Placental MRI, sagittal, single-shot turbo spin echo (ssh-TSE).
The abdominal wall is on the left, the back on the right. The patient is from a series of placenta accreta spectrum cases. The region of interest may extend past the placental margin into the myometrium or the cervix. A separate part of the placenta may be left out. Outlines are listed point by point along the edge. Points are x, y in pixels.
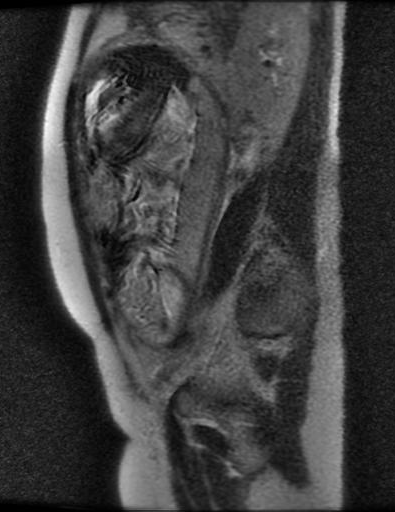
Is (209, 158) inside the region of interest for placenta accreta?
Yes, it is inside.
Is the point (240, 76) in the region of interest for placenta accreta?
No, it is outside.
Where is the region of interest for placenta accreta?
Region of interest for placenta accreta: outline 201,74 221,104 226,149 193,290 173,259 183,187 199,139 199,100 191,79.